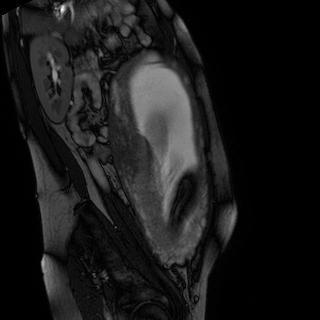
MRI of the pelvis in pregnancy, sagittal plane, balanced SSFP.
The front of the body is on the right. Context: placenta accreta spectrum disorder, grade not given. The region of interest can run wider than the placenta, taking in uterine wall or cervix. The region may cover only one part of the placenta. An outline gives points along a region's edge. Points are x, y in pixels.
Measurements: From top to bottom the region of interest for placenta accreta covers roughly 45% of the picture. It takes up about 5% of the picture's area.
Region of interest for placenta accreta: outline (118, 129) (108, 129) (111, 154) (140, 226) (164, 265) (184, 263) (193, 255) (202, 234) (203, 209) (181, 237) (169, 239) (159, 213) (160, 195) (145, 142).